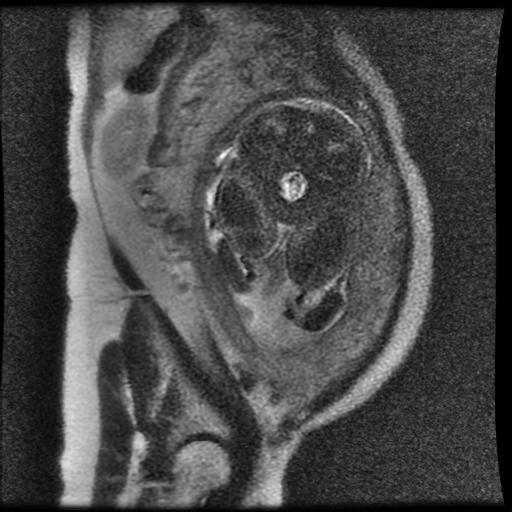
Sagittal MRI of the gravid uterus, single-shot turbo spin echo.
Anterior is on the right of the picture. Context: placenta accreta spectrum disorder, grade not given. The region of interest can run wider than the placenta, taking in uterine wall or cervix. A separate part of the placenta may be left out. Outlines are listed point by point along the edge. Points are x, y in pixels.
Measurements: The placenta accreta region of interest takes up about 4% of the picture's area.
Position of the placenta accreta region of interest: outline 401,206 356,258 338,317 314,336 267,347 251,361 276,387 311,394 338,380 366,351 390,305 405,246.